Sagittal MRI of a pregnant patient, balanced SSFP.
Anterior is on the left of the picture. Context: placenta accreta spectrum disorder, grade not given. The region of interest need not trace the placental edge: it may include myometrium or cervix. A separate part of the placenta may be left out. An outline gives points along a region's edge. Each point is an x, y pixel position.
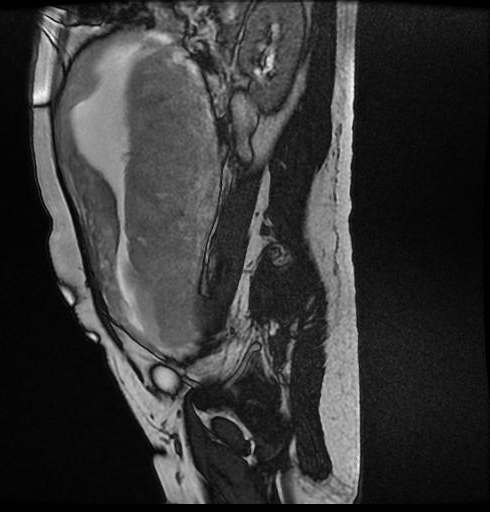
- The placenta accreta region of interest spans about 65% of the picture's height.
- It fills about 12% of the picture.
Placenta accreta region of interest: outline 106,36 88,92 68,111 68,133 114,197 114,276 124,315 140,330 140,285 127,223 133,76 143,61 174,44 198,68 212,104 219,190 202,263 202,340 175,361 155,354 114,319 57,153 55,106 67,76 90,44.